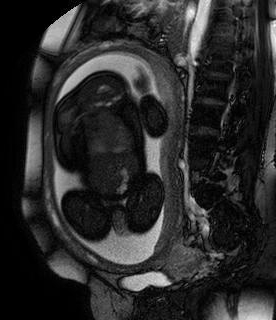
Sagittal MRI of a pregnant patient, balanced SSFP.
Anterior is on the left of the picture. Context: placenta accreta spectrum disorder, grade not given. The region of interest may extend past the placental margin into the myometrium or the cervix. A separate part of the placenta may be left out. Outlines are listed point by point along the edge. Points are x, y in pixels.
Position of the placenta accreta region of interest: outline (145, 48) (157, 52) (165, 59) (182, 85) (185, 104) (184, 133) (176, 167) (182, 175) (182, 241) (187, 247) (201, 253) (198, 267) (192, 276) (174, 276) (159, 268) (153, 259) (165, 212) (160, 158) (170, 125) (156, 75) (138, 49).
The region fills about 6% of the picture. From top to bottom the region covers roughly 70% of the picture.